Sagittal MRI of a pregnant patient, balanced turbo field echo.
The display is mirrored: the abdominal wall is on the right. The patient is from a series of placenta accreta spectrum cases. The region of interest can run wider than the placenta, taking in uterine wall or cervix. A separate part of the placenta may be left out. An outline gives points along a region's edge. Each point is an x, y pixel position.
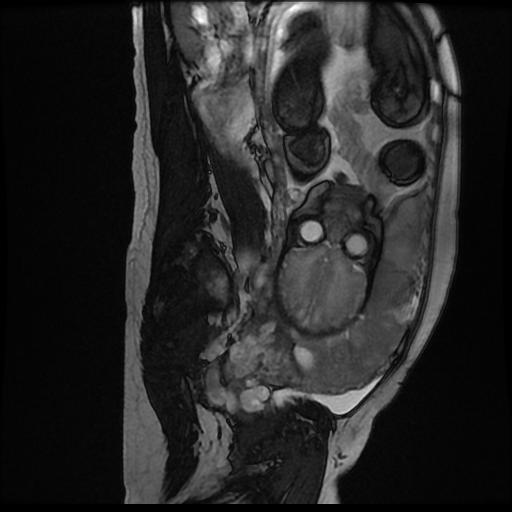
Position of the placental region of interest: outline 437,172 393,211 374,289 358,317 329,340 300,338 277,315 272,287 283,216 253,283 246,327 211,370 210,395 226,406 248,407 283,387 316,393 362,387 391,366 428,279.
- The region fills about 7% of the picture.